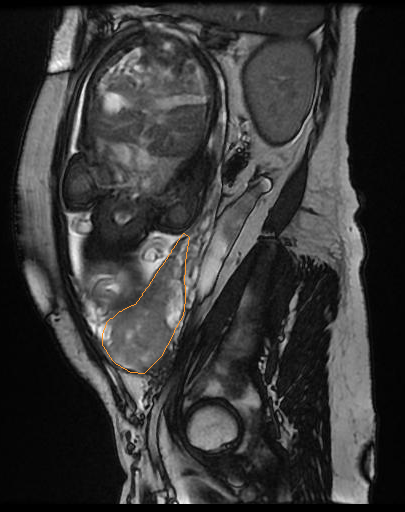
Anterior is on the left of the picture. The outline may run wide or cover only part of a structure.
Sagittal MRI of a pregnant patient, balanced steady-state free precession, with an outline drawn in.
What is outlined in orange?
The region of interest for placenta accreta. It is at most about 40% as thick as it is long. It fills about 3% of the picture.